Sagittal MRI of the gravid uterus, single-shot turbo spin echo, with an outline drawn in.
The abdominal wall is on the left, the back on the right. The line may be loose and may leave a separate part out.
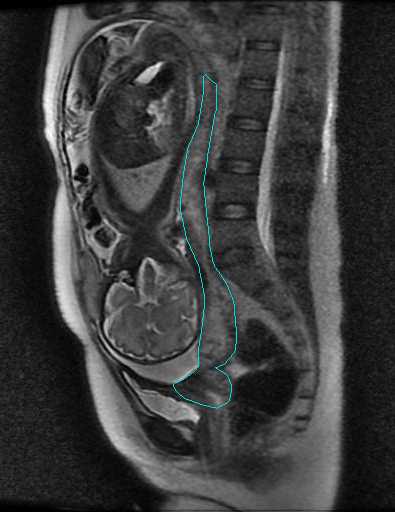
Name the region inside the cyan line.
The placenta accreta region of interest. It spans about 65% of the picture's height. It fills about 4% of the picture.